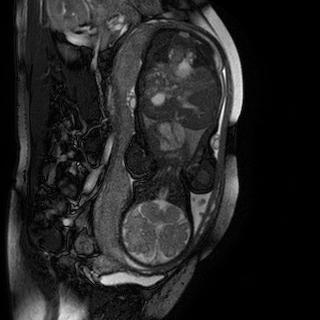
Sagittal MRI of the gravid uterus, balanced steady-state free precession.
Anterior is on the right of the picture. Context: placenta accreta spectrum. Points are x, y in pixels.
Paraspinal muscle: (44, 41).
Fetal trunk: (156, 81) and (190, 120).
Placenta: (125, 83) and (115, 184).
Fetal limb: (206, 162).
Fetal brain: (173, 229) and (145, 244).